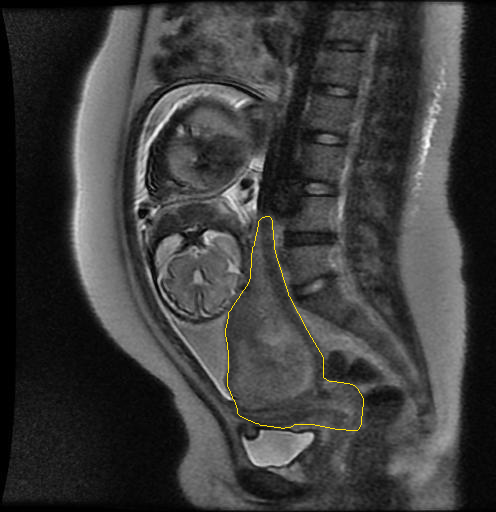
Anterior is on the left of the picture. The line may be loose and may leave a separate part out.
MRI of the pelvis in pregnancy, sagittal plane, single-shot turbo spin echo, with an outline drawn in.
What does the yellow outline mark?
The placental region of interest. From top to bottom the region covers roughly 40% of the picture.